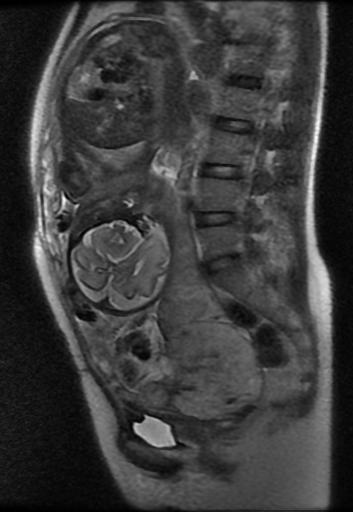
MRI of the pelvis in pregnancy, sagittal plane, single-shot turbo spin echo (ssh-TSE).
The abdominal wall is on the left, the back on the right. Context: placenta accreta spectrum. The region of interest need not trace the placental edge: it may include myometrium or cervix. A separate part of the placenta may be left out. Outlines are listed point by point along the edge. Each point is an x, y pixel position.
Position of the placental region of interest: outline 176,186 186,194 192,244 203,275 222,314 248,333 258,362 259,392 247,412 200,418 163,415 131,401 117,388 140,391 158,385 173,372 174,352 161,305 174,240 169,198.
From top to bottom the region covers roughly 45% of the picture.